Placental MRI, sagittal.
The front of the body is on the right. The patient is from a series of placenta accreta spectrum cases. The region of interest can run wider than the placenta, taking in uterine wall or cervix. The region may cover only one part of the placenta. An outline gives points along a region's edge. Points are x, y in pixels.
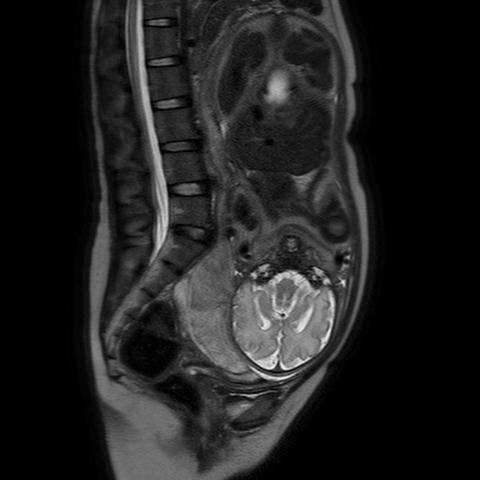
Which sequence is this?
Single-shot TSE.
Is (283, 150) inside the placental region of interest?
No, it is outside.
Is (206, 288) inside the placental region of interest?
Yes.
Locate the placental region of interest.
Placental region of interest: outline 223,39 203,73 202,87 208,138 219,178 220,236 211,251 174,287 186,340 186,351 177,362 184,368 207,376 236,383 258,383 259,380 230,345 226,327 231,287 229,163 218,129 214,98.